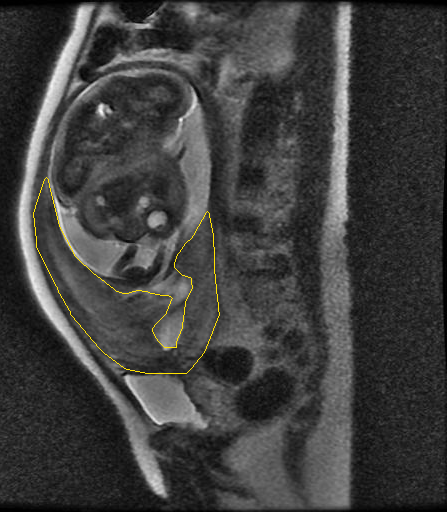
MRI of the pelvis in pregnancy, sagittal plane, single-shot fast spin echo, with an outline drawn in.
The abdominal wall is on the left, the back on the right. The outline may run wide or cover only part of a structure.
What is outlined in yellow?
The placenta accreta region of interest. It spans about 40% of the picture's height.